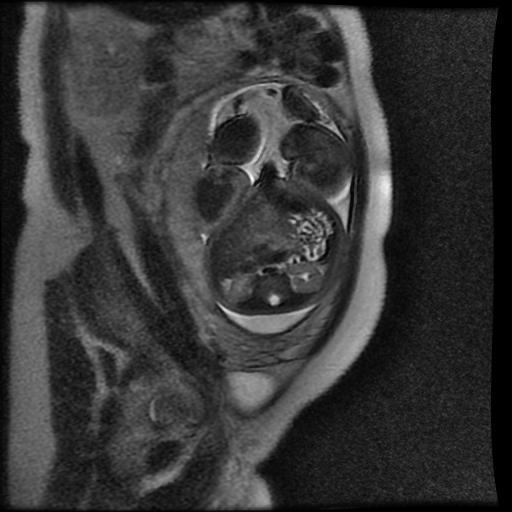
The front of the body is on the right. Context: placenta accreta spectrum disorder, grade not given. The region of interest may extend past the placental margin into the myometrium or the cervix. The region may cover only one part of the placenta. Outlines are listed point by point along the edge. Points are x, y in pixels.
Sagittal MRI of a pregnant patient, single-shot turbo spin echo (ssh-TSE).
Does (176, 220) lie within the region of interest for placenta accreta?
Yes, it is inside.
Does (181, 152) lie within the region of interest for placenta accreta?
Yes.
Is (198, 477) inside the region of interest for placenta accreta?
No, it is outside.
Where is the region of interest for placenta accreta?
Region of interest for placenta accreta: outline 227,81 195,95 172,119 152,162 145,206 204,338 221,361 245,368 306,354 235,329 218,313 206,283 189,195 209,108.